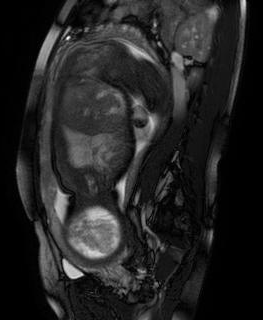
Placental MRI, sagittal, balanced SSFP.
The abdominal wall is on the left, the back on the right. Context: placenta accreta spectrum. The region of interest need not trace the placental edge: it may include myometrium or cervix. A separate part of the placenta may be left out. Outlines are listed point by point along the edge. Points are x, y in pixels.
Position of the placental region of interest: outline (50, 83) (52, 85) (52, 93) (48, 130) (48, 165) (53, 177) (55, 190) (52, 202) (60, 227) (60, 237) (63, 245) (80, 262) (93, 266) (120, 265) (127, 272) (123, 279) (114, 280) (103, 278) (95, 273) (87, 272) (74, 265) (64, 256) (47, 225) (45, 206) (40, 192) (39, 151) (40, 127) (44, 114) (45, 94) (48, 84).
Measurements: The region fills about 3% of the picture.